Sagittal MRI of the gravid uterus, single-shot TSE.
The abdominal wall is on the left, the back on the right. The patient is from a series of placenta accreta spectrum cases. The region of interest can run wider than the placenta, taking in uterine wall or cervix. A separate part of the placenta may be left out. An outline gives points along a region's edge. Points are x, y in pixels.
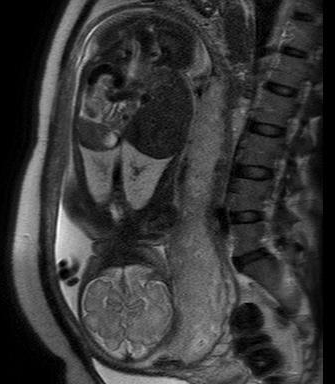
The placenta accreta region of interest fills about 11% of the picture. From top to bottom the region covers roughly 80% of the picture.
Position of the placenta accreta region of interest: outline 215,75 228,79 231,116 217,222 236,281 236,298 227,314 229,345 230,353 244,360 249,370 237,379 195,380 168,376 159,366 170,355 183,324 169,258 181,222 187,156 202,100.